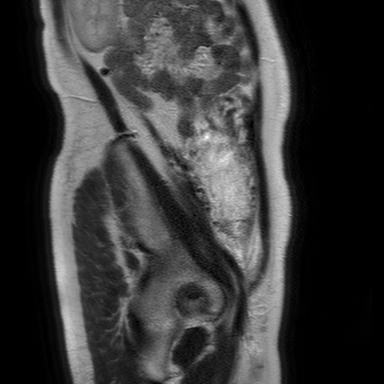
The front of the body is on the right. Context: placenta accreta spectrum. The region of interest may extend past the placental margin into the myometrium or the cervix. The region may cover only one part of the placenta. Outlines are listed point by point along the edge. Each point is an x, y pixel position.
Sagittal MRI of the gravid uterus, single-shot turbo spin echo.
Position of the region of interest for placenta accreta: outline 222,132 191,136 180,153 181,167 219,234 241,240 251,234 257,211 255,166 246,149.
At its thickest the region measures about 55% of its long extent. It fills about 4% of the picture.